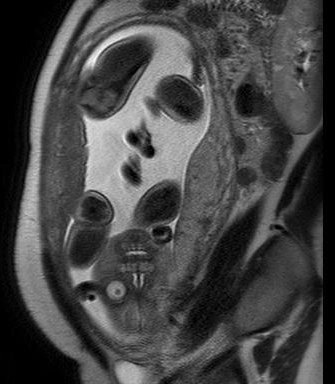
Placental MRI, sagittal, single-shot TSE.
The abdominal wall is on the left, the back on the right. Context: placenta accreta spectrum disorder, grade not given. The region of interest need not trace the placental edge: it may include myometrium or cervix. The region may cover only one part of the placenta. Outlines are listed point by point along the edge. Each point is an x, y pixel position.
- The placenta accreta region of interest takes up about 5% of the picture's area.
- From top to bottom the region covers roughly 45% of the picture.
Position of the placenta accreta region of interest: outline 223,105 235,166 232,193 221,227 194,275 181,280 174,253 186,199 186,172.